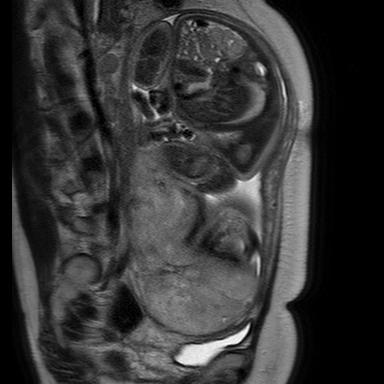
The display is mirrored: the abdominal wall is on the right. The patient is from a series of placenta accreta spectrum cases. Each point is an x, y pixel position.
MRI of the pelvis in pregnancy, sagittal plane, single-shot TSE.
Fetal trunk: (208, 50) and (238, 94).
Placenta: (132, 202).
Subcutaneous fat: (287, 277) and (275, 325).
Rectum or sigmoid colon: (123, 317).
Maternal bladder: (199, 355).